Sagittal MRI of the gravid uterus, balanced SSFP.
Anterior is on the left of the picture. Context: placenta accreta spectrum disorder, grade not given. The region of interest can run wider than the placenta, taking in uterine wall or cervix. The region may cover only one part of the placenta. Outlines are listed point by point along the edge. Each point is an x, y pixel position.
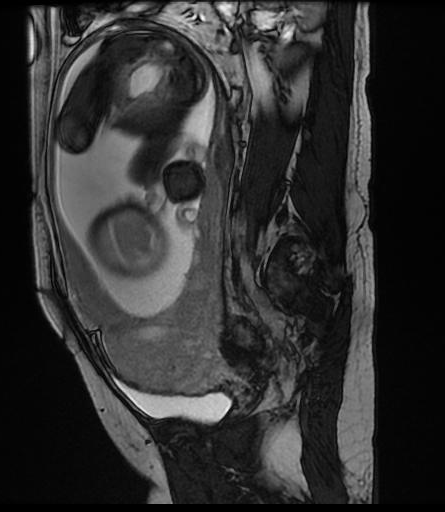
Position of the placental region of interest: outline (209, 161) (225, 194) (225, 321) (220, 347) (229, 363) (247, 370) (252, 385) (237, 398) (223, 391) (204, 395) (137, 392) (117, 376) (101, 333) (85, 329) (69, 304) (51, 198) (68, 233) (116, 304) (137, 316) (163, 316) (185, 288).
From top to bottom the region covers roughly 45% of the picture. It fills about 8% of the picture.